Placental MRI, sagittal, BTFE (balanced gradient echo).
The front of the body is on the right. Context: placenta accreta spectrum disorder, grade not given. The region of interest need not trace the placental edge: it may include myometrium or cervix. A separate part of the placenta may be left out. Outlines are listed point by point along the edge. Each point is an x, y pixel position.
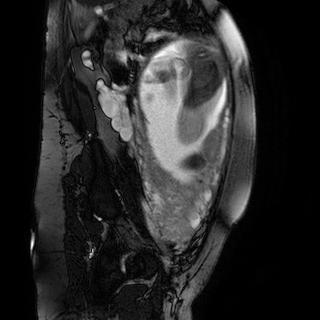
Position of the placenta accreta region of interest: outline 136,98 136,156 146,187 144,205 147,216 159,237 183,245 193,234 205,212 222,163 229,124 227,107 206,135 203,148 205,162 202,168 192,180 177,183 170,171 153,155.
Measurements: The region fills about 6% of the picture.